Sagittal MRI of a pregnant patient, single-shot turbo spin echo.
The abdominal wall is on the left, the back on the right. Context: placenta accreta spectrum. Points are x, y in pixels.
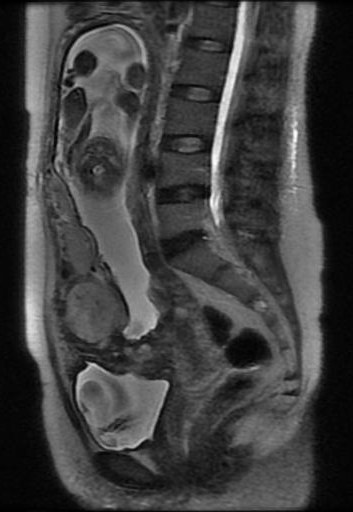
Position of the subcutaneous fat: (296, 232).
Position of the cervix: (181, 329).
Position of the rectum or sigmoid colon: (248, 348).
Position of the maternal bladder: (143, 399).
Position of the pubic bone: (121, 470).